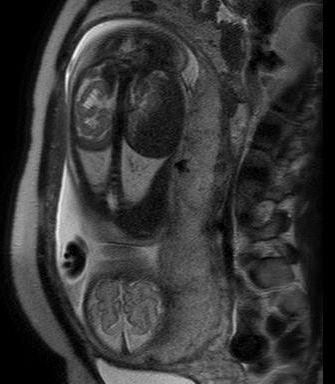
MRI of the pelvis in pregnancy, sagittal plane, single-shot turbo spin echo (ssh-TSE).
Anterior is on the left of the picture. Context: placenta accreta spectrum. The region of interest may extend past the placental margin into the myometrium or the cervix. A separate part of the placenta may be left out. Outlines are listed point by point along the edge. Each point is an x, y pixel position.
Position of the region of interest for placenta accreta: outline (207, 65) (219, 77) (228, 114) (225, 189) (213, 223) (229, 295) (222, 347) (243, 370) (237, 380) (229, 381) (203, 381) (134, 361) (178, 328) (177, 301) (163, 255) (179, 219) (178, 194) (191, 166) (194, 94) (200, 71).
Measurements: The region is at most about 15% as thick as it is long.